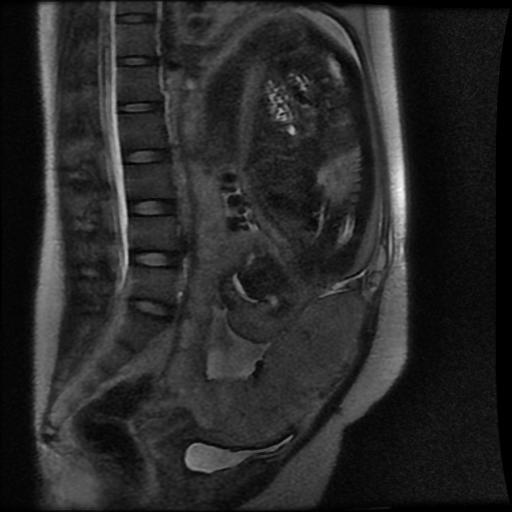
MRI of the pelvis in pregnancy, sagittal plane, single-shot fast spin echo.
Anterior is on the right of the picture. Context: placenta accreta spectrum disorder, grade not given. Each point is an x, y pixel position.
Maternal vertebral body: (159, 232).
Placenta: (322, 350).
Amniotic fluid: (238, 360).
Rectum or sigmoid colon: (101, 425).
Maternal bladder: (197, 460).
Subcutaneous fat: (75, 477) and (285, 484).